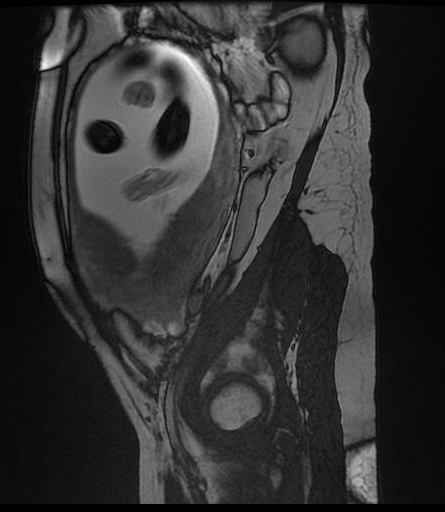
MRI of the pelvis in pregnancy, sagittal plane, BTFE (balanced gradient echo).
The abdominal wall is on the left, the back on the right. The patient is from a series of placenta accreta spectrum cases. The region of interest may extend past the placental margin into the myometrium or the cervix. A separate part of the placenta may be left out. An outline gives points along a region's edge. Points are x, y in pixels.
The region of interest for placenta accreta spans about 45% of the picture's height.
{"region of interest for placenta accreta": "outline 225,106 239,137 239,183 232,209 189,289 184,326 161,334 142,330 120,310 104,310 83,277 72,246 78,213 82,206 103,219 122,235 136,258 147,262 204,181 215,155"}